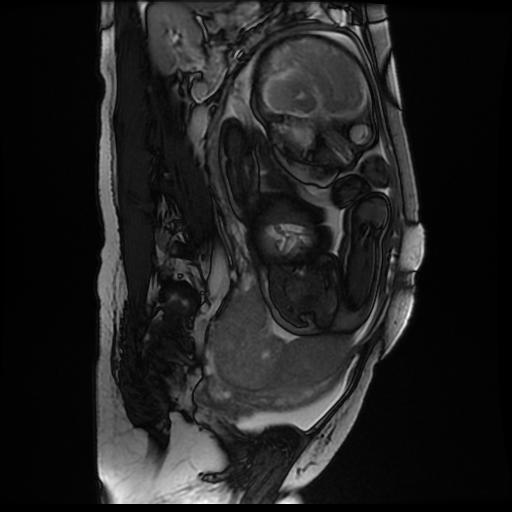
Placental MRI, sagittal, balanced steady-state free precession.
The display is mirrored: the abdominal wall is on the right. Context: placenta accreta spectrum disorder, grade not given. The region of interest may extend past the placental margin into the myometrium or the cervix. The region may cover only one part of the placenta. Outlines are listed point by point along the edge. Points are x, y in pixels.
- The placental region of interest spans about 30% of the picture's height.
Placental region of interest: outline 243,261 206,329 205,379 194,390 199,406 223,416 314,399 335,383 353,335 282,341 263,327 263,305.